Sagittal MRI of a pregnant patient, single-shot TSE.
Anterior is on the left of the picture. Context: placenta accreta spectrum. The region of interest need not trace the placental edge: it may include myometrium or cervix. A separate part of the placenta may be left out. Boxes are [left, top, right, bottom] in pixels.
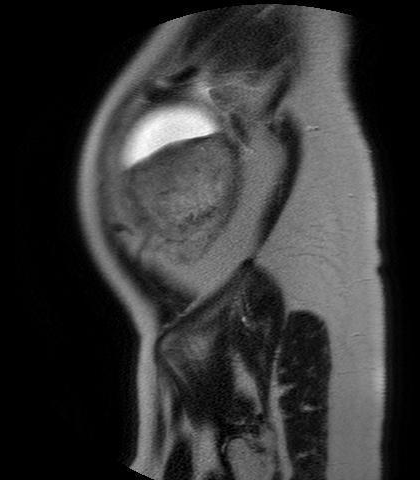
Measurements: The region of interest for placenta accreta takes up about 5% of the picture's area.
Region of interest for placenta accreta: box [109, 132, 236, 256].